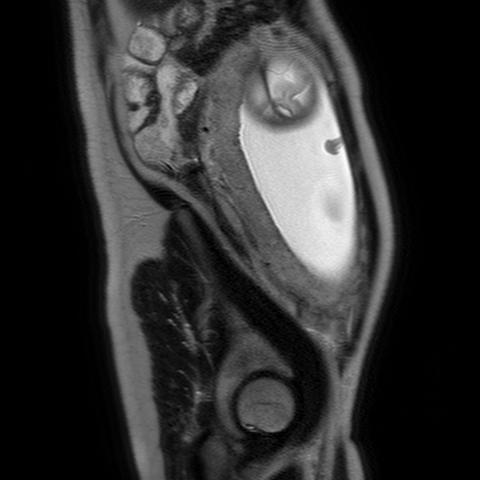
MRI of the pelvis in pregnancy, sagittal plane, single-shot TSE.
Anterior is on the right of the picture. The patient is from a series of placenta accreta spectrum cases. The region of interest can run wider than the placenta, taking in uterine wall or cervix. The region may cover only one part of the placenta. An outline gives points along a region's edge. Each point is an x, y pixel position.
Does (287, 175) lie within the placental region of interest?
No.
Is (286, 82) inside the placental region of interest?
No.
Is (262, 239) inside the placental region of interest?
Yes, it is inside.
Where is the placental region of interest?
Placental region of interest: outline 242,40 216,63 201,109 199,148 227,219 270,295 322,331 340,326 353,305 340,289 320,283 288,249 251,183 236,115 252,57.